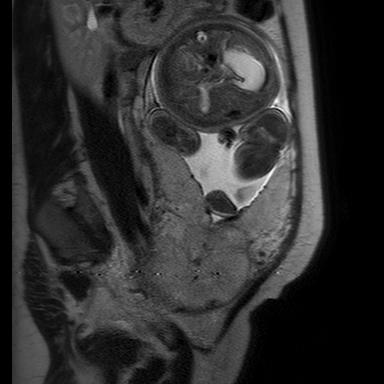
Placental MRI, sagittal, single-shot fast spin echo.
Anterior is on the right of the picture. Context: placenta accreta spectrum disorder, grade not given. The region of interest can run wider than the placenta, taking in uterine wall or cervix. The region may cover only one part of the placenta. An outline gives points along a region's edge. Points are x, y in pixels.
Position of the placenta accreta region of interest: outline 142,134 154,165 155,185 155,217 139,278 145,301 176,309 213,309 227,303 264,273 282,248 294,215 286,155 253,202 213,226 199,188 179,157.
- The region fills about 11% of the picture.